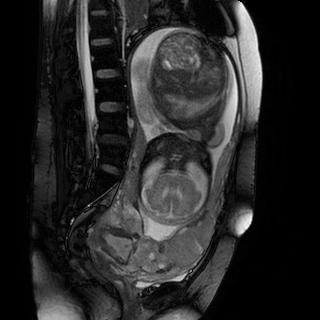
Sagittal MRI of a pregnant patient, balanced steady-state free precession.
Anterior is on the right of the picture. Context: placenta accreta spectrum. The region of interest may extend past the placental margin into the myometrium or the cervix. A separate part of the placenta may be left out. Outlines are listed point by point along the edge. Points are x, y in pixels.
{"placental region of interest": "outline 136,122 134,142 112,204 88,231 88,245 94,265 106,274 145,280 176,276 198,263 208,246 223,195 222,175 234,147 231,140 218,161 206,206 172,235 154,241 142,232 136,207 145,145"}
The region fills about 8% of the picture. From top to bottom the region covers roughly 50% of the picture.